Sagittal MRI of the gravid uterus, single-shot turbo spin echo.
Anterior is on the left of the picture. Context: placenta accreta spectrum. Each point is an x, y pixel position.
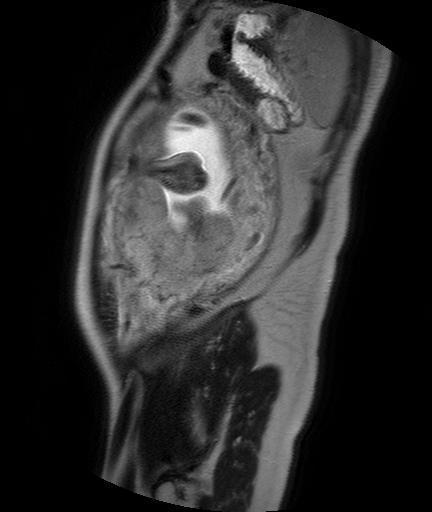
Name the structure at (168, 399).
Hip or thigh muscle.
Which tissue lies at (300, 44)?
Maternal liver.
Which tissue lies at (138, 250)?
Placenta.
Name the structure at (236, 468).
Gluteal muscle.
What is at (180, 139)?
Amniotic fluid.